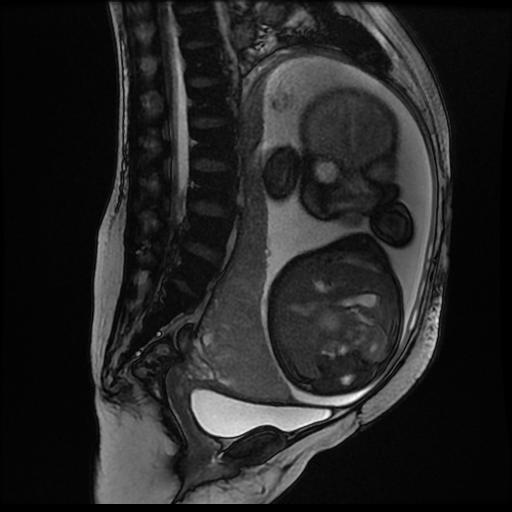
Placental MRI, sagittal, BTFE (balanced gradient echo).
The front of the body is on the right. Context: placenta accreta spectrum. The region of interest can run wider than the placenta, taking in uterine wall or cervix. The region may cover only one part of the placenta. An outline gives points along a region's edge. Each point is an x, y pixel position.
Placental region of interest: outline (258, 79) (243, 107) (244, 190) (240, 233) (220, 283) (187, 345) (184, 358) (174, 365) (167, 378) (169, 396) (183, 389) (201, 387) (249, 400) (293, 402) (278, 377) (258, 315) (266, 256) (264, 196) (258, 164) (261, 117) (261, 84).
The region takes up about 5% of the picture's area. From top to bottom the region covers roughly 65% of the picture.